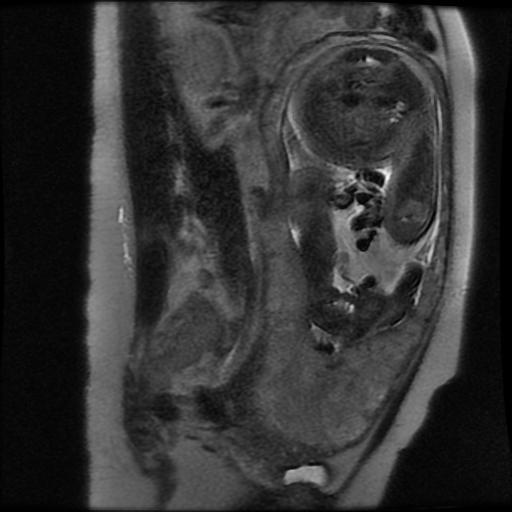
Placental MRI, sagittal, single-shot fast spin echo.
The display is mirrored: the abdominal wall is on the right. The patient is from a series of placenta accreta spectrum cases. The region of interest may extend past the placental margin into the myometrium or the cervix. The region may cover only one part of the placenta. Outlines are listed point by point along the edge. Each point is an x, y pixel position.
The region of interest for placenta accreta takes up about 9% of the picture's area. From top to bottom the region covers roughly 60% of the picture.
Position of the region of interest for placenta accreta: outline (281, 143) (271, 161) (265, 314) (248, 398) (233, 431) (243, 454) (273, 461) (343, 451) (364, 432) (405, 370) (438, 293) (431, 264) (409, 317) (334, 356) (314, 354) (302, 265) (284, 219).